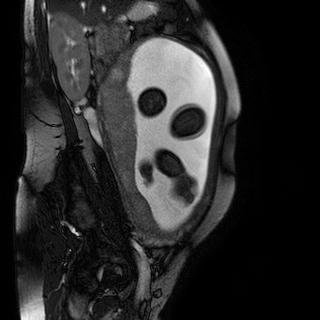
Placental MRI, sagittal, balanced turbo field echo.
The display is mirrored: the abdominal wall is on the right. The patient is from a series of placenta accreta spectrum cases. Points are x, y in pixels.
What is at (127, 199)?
Placenta.
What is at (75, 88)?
Maternal kidney.
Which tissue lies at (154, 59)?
Amniotic fluid.
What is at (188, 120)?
Fetal limb.